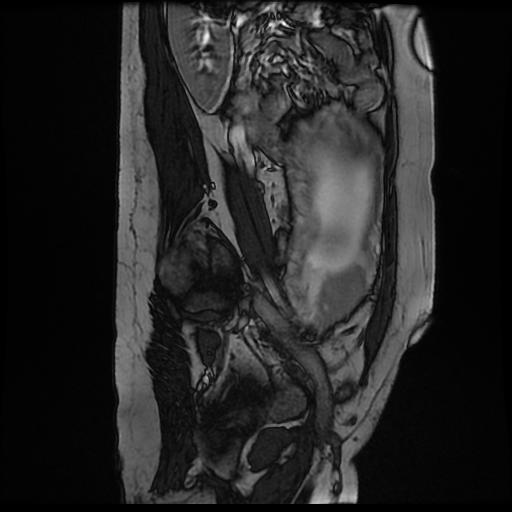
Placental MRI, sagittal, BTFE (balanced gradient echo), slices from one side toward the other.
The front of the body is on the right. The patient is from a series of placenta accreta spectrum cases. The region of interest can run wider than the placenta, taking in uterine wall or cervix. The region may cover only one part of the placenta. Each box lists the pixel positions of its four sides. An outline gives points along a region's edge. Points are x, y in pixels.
Image 1: region of interest for placenta accreta, box left=288, top=263, right=371, bottom=328.
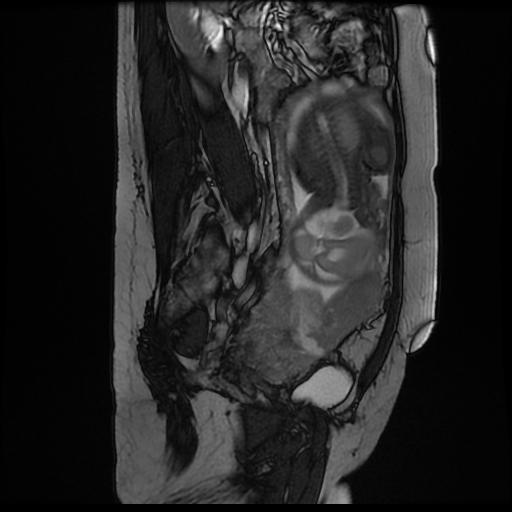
Image 2: region of interest, outline (278, 162) (276, 182) (283, 231) (279, 254) (261, 296) (240, 320) (229, 356) (249, 382) (261, 378) (284, 386) (296, 383) (310, 366) (337, 360) (339, 344) (378, 316) (385, 282) (379, 270) (352, 281) (322, 303) (315, 292) (285, 285) (289, 260) (286, 236) (293, 204) (286, 174).
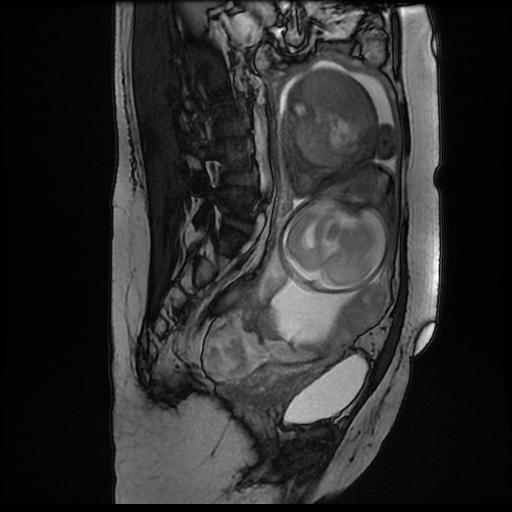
Image 3: region of interest, outline (280, 187) (263, 255) (246, 287) (214, 318) (203, 342) (203, 362) (215, 389) (251, 410) (286, 406) (376, 323) (392, 302) (388, 268) (344, 305) (336, 324) (322, 337) (299, 345) (281, 337) (270, 301) (283, 285) (275, 237) (288, 193).
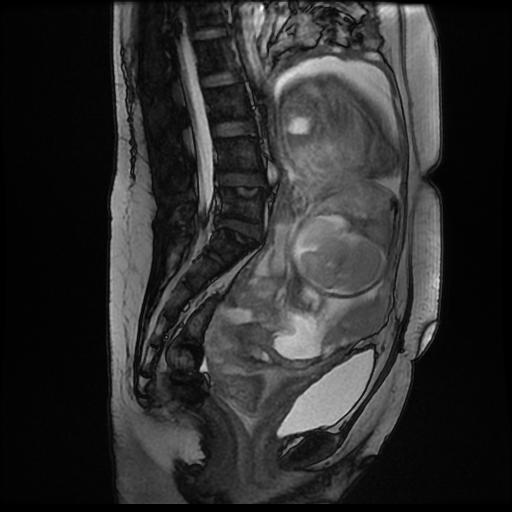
Image 4: region of interest, outline (285, 177) (264, 245) (246, 263) (215, 311) (205, 341) (215, 385) (231, 404) (258, 414) (284, 408) (330, 372) (362, 338) (384, 327) (393, 307) (394, 252) (379, 295) (343, 318) (324, 339) (318, 355) (291, 359) (271, 347) (270, 337) (287, 328) (272, 305) (273, 292) (284, 276) (285, 234) (293, 215).
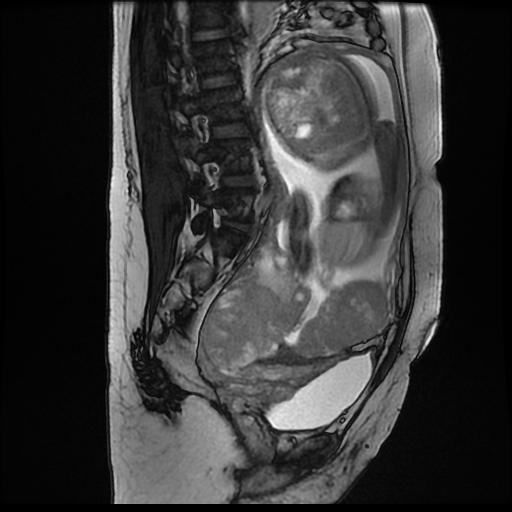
Image 5: region of interest, outline (279, 175) (261, 235) (219, 289) (204, 320) (199, 348) (198, 369) (224, 405) (241, 410) (256, 411) (288, 400) (300, 386) (344, 358) (356, 343) (378, 333) (391, 311) (392, 287) (387, 282) (347, 283) (326, 297) (319, 315) (306, 323) (293, 347) (284, 344) (283, 336) (309, 291) (298, 280) (276, 238) (276, 225) (289, 201) (288, 186).
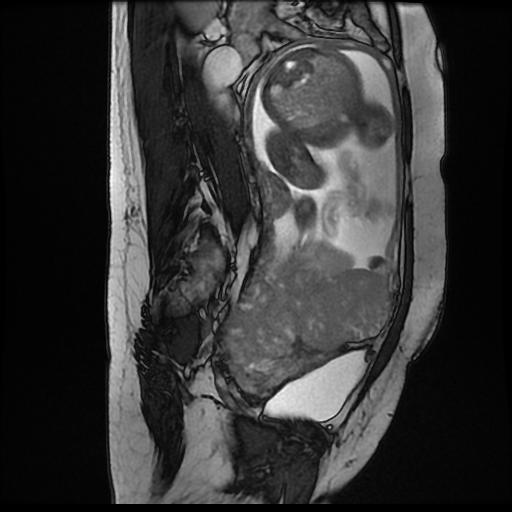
Image 6: region of interest, outline (265, 167) (257, 254) (221, 337) (241, 392) (271, 395) (346, 351) (349, 341) (380, 333) (399, 291) (384, 271) (354, 269) (347, 251) (318, 239) (304, 240) (271, 270) (273, 225) (290, 194) (285, 180).
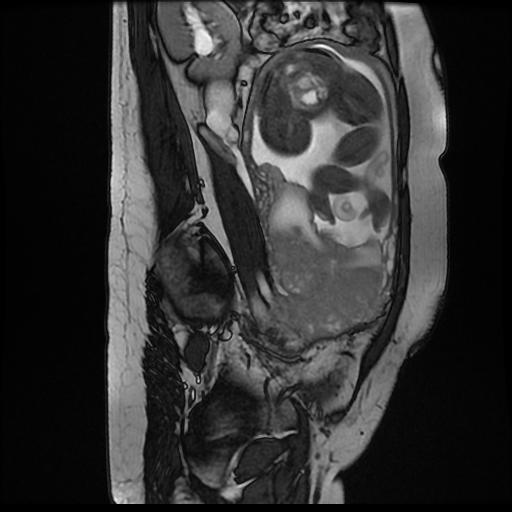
Image 7: region of interest, outline (267, 164) (246, 168) (276, 283) (275, 295) (255, 317) (255, 331) (269, 352) (297, 356) (378, 316) (395, 277) (397, 231) (395, 223) (381, 240) (330, 241) (315, 227) (303, 189).
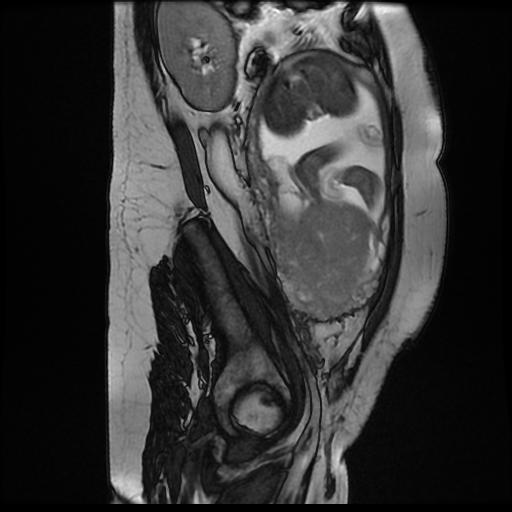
Image 8: region of interest, outline (252, 155) (247, 157) (254, 191) (285, 295) (295, 311) (325, 320) (356, 310) (372, 294) (383, 270) (386, 210) (380, 226) (356, 206) (345, 203) (313, 202) (304, 214) (286, 162) (278, 156) (267, 160).
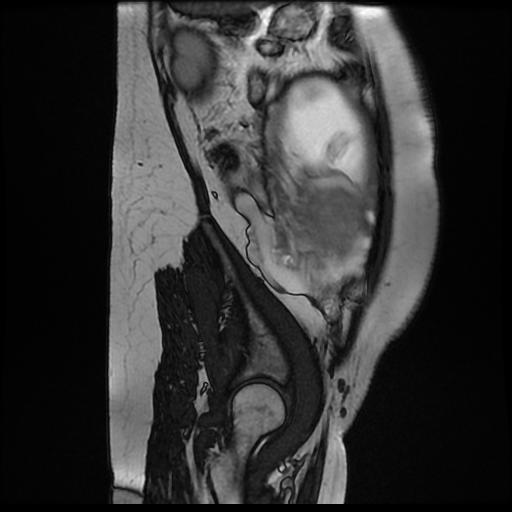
Image 9: region of interest, box left=267, top=149, right=372, bottom=286.